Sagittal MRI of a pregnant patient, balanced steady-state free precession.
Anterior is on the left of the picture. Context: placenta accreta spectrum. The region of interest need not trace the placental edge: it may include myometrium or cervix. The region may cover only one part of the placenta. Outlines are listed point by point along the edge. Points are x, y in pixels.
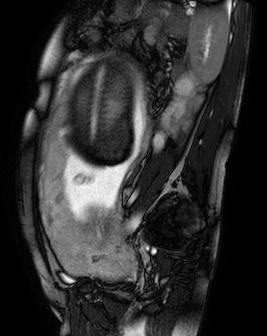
Position of the region of interest for placenta accreta: outline 62,82 66,113 55,128 63,143 59,172 62,192 67,209 80,223 101,221 114,209 121,214 139,264 134,277 117,283 71,276 56,261 43,228 37,190 41,144.
The region spans about 60% of the picture's height. It is at most about 25% as thick as it is long.